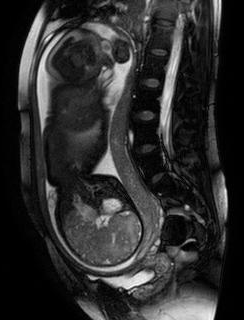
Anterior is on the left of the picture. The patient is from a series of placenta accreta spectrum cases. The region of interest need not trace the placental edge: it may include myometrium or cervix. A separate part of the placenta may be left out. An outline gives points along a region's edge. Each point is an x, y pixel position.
Sagittal MRI of a pregnant patient.
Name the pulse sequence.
Balanced turbo field echo.
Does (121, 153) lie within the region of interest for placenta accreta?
Yes, it lies within the region.
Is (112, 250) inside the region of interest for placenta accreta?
No, it is outside.
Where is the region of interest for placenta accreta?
Region of interest for placenta accreta: outline (132, 69) (135, 73) (127, 119) (127, 144) (141, 177) (164, 209) (158, 252) (166, 253) (170, 261) (165, 271) (159, 274) (151, 265) (136, 266) (145, 235) (144, 216) (125, 187) (110, 150) (110, 128).